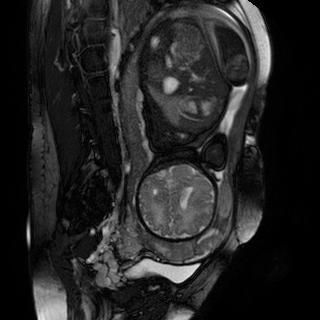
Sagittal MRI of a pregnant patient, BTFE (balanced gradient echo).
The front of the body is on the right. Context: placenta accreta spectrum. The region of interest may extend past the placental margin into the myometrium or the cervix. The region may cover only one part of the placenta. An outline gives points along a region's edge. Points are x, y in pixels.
Placenta accreta region of interest: outline 136,52 120,95 122,135 132,169 121,191 119,228 111,252 123,269 144,256 170,264 197,262 225,239 232,205 229,184 225,173 214,227 199,238 172,243 157,240 142,230 134,209 134,188 147,154 141,144 142,131 134,105 139,74.
- From top to bottom the region covers roughly 70% of the picture.